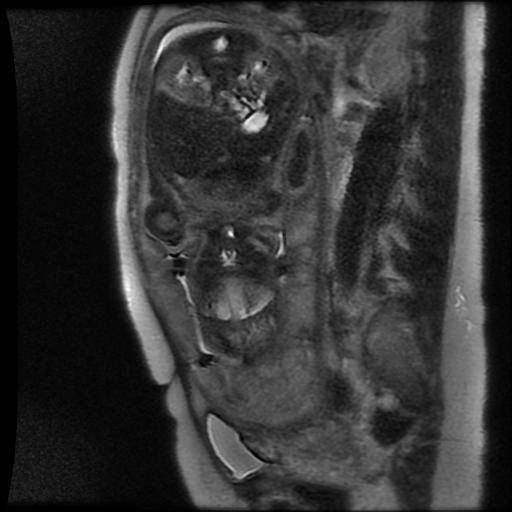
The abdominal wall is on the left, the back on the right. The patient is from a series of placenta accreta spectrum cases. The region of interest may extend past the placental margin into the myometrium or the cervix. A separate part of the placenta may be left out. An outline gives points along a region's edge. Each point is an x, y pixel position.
Sagittal MRI of the gravid uterus, single-shot fast spin echo.
The placenta accreta region of interest fills about 7% of the picture.
Placenta accreta region of interest: outline (321, 168) (321, 362) (333, 373) (322, 407) (287, 429) (219, 416) (155, 306) (142, 236) (155, 243) (177, 277) (204, 361) (248, 365) (263, 355) (276, 328) (286, 277) (285, 222).